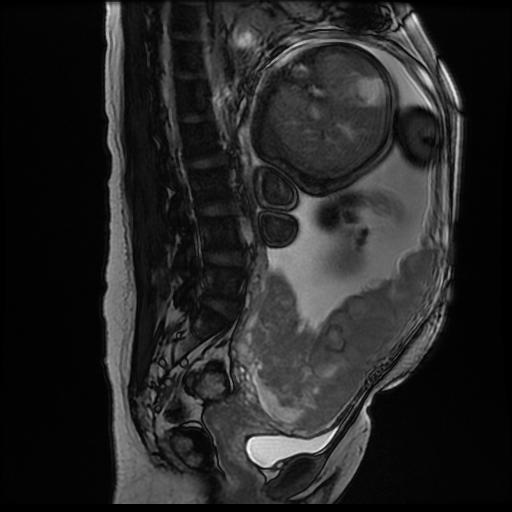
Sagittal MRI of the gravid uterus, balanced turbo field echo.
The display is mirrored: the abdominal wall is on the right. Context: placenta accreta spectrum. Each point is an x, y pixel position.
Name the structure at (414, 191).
Amniotic fluid.
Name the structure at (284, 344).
Placenta.
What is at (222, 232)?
Maternal vertebral body.